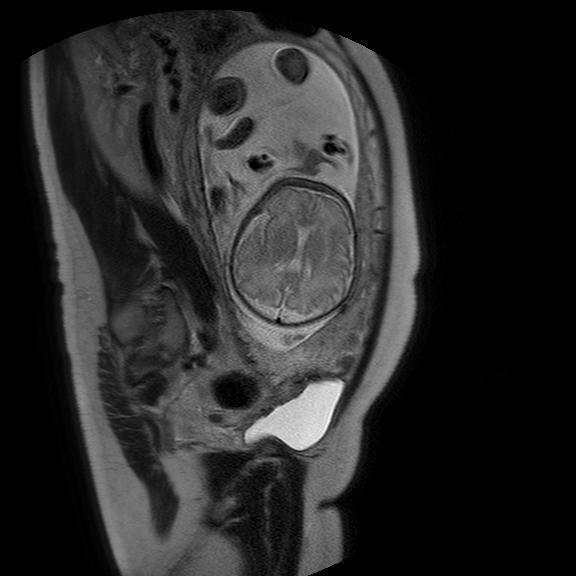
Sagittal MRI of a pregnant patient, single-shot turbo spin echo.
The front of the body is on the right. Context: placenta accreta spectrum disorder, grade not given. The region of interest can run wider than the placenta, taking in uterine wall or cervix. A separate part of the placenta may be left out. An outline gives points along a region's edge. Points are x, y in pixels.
From top to bottom the placenta accreta region of interest covers roughly 45% of the picture.
Position of the placenta accreta region of interest: outline 373,116 362,151 359,179 362,262 354,291 334,316 298,348 272,353 241,336 255,373 310,381 344,371 370,327 387,243 388,199 383,140.